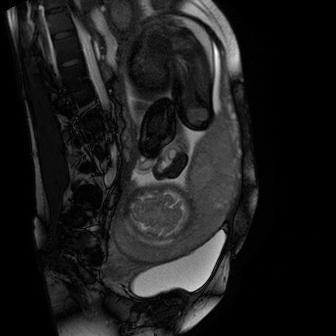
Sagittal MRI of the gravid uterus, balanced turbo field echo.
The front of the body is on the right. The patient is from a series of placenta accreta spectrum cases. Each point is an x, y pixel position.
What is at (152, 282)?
Maternal bladder.
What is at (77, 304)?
Rectum or sigmoid colon.
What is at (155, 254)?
Placenta.
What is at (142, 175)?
Amniotic fluid.
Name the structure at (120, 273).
Cervix.